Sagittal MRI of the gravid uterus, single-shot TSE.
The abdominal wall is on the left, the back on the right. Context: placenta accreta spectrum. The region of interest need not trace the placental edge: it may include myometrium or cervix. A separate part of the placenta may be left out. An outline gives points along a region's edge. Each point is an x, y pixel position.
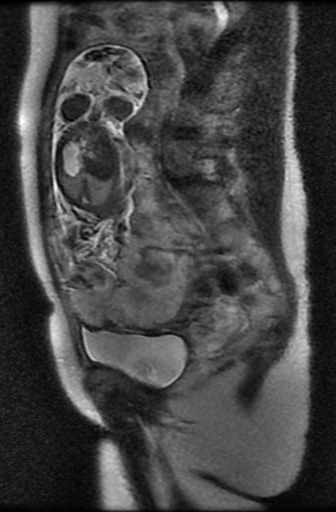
- The placenta accreta region of interest is at most about 45% as thick as it is long.
Position of the placenta accreta region of interest: outline (140, 148) (206, 234) (219, 294) (243, 314) (245, 332) (237, 340) (201, 352) (172, 333) (95, 332) (80, 319) (64, 283) (92, 290) (121, 284) (117, 260) (130, 232).